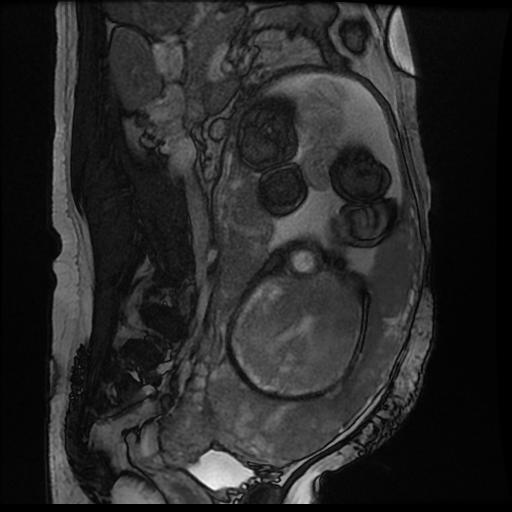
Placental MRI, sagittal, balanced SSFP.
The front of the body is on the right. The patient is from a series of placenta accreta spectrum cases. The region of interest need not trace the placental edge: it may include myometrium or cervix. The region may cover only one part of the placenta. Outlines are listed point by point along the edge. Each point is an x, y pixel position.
Position of the region of interest for placenta accreta: outline 225,145 215,192 219,268 206,327 183,392 163,416 159,443 166,458 185,464 207,448 224,446 278,466 332,440 390,374 415,278 415,224 403,197 395,227 375,258 367,334 346,379 306,401 264,398 235,378 224,332 230,299 271,237 270,220.
- The region fills about 10% of the picture.
- It spans about 65% of the picture's height.